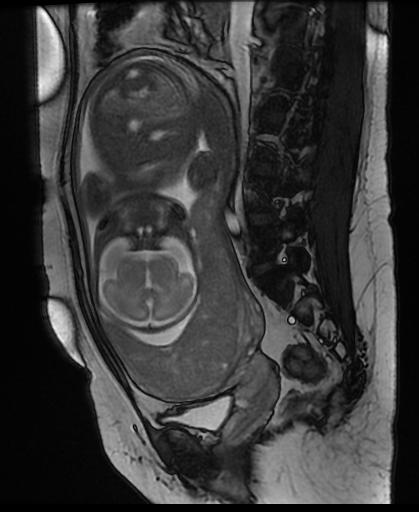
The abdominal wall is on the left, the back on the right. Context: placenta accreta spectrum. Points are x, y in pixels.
Sagittal MRI of the gravid uterus, BTFE (balanced gradient echo).
{"paraspinal muscle": "(336, 60), (327, 118) and (324, 218)", "maternal vertebral body": "(270, 117) and (270, 177)", "fetal trunk": "(122, 152)", "placenta": "(211, 265)"}